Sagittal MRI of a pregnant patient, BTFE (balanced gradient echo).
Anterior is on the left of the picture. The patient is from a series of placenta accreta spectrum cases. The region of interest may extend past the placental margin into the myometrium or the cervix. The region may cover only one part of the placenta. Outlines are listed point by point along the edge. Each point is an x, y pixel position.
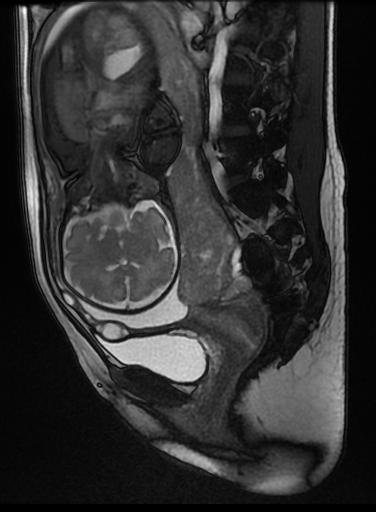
- The placental region of interest spans about 70% of the picture's height.
Placental region of interest: outline (154, 4) (163, 4) (175, 15) (186, 53) (203, 81) (206, 128) (199, 150) (223, 197) (236, 237) (229, 255) (232, 276) (219, 300) (252, 294) (265, 312) (267, 331) (260, 347) (241, 359) (214, 332) (189, 322) (190, 310) (179, 291) (184, 245) (170, 180) (184, 148) (185, 128) (164, 86) (157, 41) (139, 9).